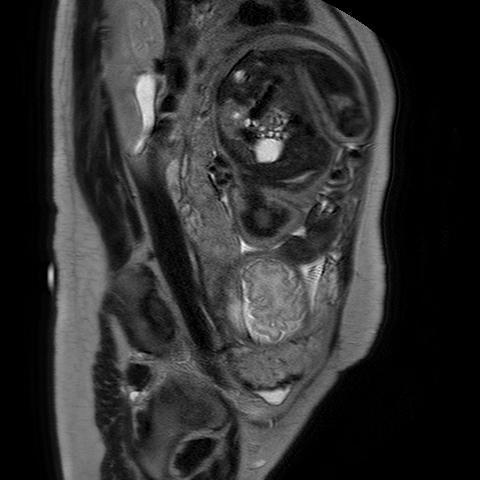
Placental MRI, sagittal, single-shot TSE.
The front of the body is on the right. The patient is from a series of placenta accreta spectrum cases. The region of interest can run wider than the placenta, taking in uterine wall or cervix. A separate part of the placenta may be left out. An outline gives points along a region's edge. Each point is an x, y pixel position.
Position of the placenta accreta region of interest: outline (202, 99) (195, 109) (184, 143) (180, 197) (184, 221) (198, 249) (217, 336) (232, 368) (248, 389) (255, 391) (278, 387) (300, 379) (321, 358) (333, 309) (332, 270) (323, 301) (303, 336) (282, 346) (260, 349) (243, 343) (224, 329) (218, 313) (220, 285) (233, 263) (237, 242) (228, 216) (209, 183) (207, 165) (213, 147).
From top to bottom the region covers roughly 60% of the picture. It fills about 5% of the picture.